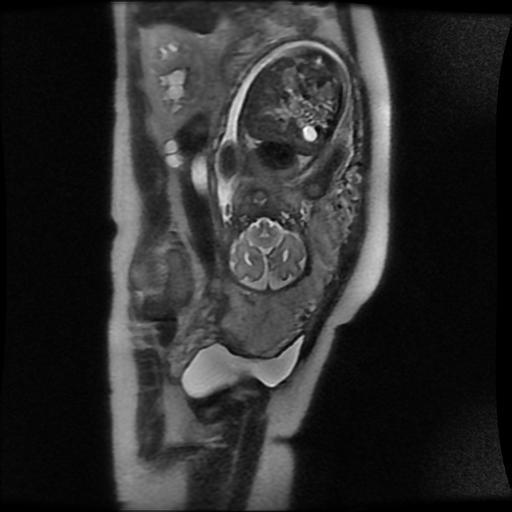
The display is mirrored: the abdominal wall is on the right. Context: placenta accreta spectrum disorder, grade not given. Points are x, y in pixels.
Sagittal MRI of a pregnant patient, single-shot turbo spin echo.
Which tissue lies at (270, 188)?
Fetal face or neck.
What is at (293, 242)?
Fetal brain.
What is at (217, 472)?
Hip or thigh muscle.
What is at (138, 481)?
Subcutaneous fat.
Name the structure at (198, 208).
Iliopsoas muscle.